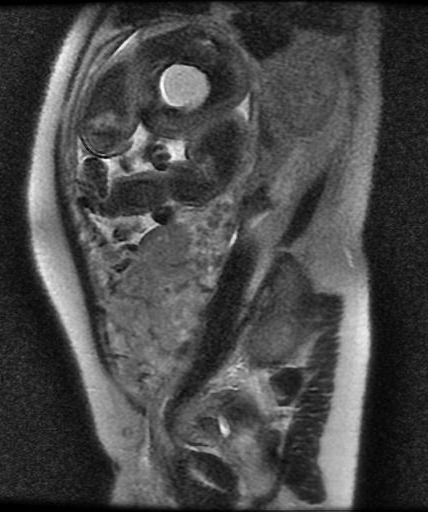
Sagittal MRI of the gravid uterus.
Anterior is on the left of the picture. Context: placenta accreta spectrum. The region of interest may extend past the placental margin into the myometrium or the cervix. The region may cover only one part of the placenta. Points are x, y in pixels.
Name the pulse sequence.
Single-shot TSE.
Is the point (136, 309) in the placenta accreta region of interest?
Yes, it lies within the region.
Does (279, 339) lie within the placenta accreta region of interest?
No.